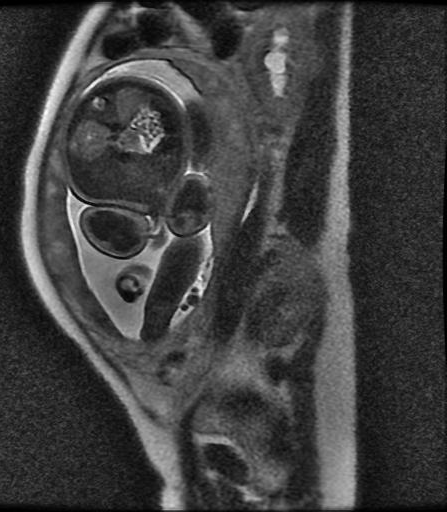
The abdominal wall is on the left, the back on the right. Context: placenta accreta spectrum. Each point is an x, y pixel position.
Sagittal MRI of the gravid uterus, single-shot turbo spin echo.
Maternal bowel: (249, 60).
Maternal kidney: (307, 62).
Placenta: (94, 312).
Subcutaneous fat: (339, 477).